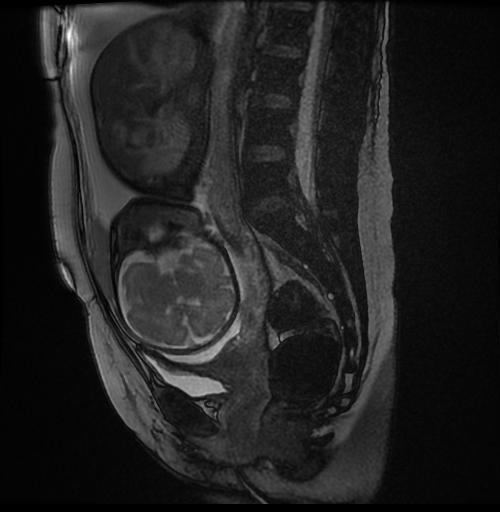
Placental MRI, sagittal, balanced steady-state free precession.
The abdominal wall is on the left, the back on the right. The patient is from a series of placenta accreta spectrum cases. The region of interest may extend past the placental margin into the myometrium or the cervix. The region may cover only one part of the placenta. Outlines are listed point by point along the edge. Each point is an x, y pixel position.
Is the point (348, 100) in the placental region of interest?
No, it is outside.
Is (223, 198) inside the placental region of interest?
Yes, it lies within the region.
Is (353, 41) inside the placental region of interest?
No, it lies outside the region.
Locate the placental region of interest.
Placental region of interest: outline 246,12 235,79 235,185 246,224 268,274 262,331 267,341 265,384 261,395 238,389 198,370 209,363 230,338 241,334 241,311 246,298 235,254 208,202 211,105 218,46 227,21.